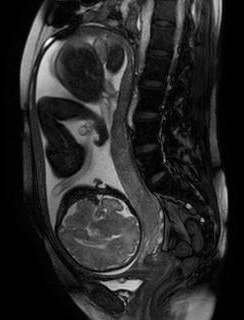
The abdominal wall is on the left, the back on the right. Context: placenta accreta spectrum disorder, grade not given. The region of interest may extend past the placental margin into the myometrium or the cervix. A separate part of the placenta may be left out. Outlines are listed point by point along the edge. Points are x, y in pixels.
MRI of the pelvis in pregnancy, sagittal plane, BTFE (balanced gradient echo).
Position of the region of interest for placenta accreta: outline 87,22 109,26 130,38 134,55 134,80 126,120 137,167 146,185 163,205 164,237 161,248 164,252 171,253 174,261 170,270 160,279 124,275 139,258 145,239 145,231 118,176 112,156 114,111 118,105 128,54 123,46 107,35 77,34 79,26.
The region is at most about 10% as thick as it is long.